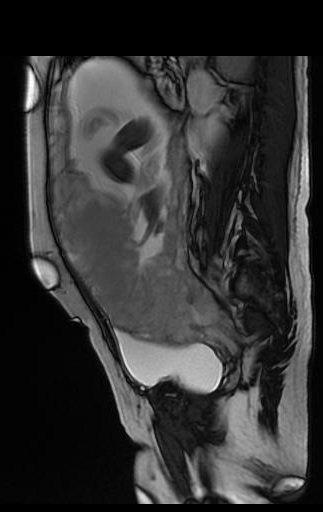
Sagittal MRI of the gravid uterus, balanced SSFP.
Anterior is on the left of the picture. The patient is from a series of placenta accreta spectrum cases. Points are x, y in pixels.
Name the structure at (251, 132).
Paraspinal muscle.
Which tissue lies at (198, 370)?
Maternal bladder.
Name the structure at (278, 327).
Gluteal muscle.
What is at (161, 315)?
Placenta.